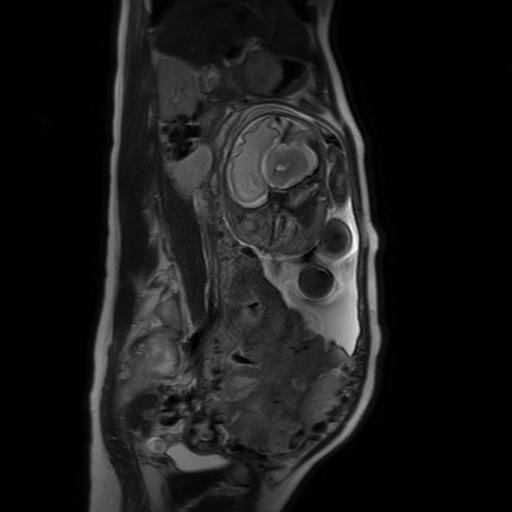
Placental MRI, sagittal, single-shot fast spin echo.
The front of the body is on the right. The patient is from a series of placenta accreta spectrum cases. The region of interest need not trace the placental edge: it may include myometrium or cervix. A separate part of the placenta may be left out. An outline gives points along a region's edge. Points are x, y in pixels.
- The placental region of interest spans about 45% of the picture's height.
- At its thickest the region measures about 60% of its long extent.
Placental region of interest: outline 227,237 213,243 218,306 201,371 179,394 181,427 198,453 282,461 341,423 359,393 362,358 358,348 346,354 340,346 330,349 322,334 306,335 299,315 262,276 252,250.